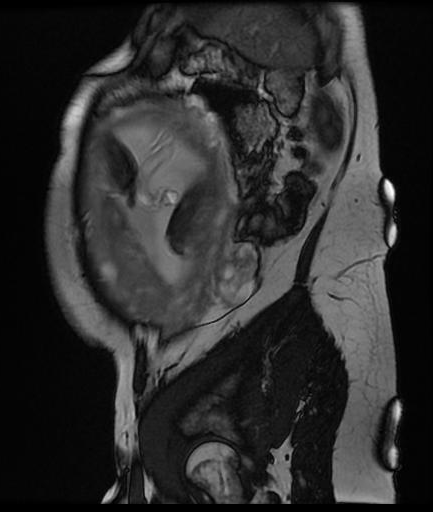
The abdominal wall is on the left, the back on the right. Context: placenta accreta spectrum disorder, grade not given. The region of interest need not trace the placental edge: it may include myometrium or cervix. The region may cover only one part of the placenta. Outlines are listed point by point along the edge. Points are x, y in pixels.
Placental MRI, sagittal, balanced turbo field echo.
Placental region of interest: outline (106, 194) (128, 220) (154, 269) (181, 287) (195, 276) (226, 197) (224, 247) (198, 307) (181, 321) (138, 318) (102, 289) (87, 238) (89, 202).
The region takes up about 4% of the picture's area. It spans about 25% of the picture's height.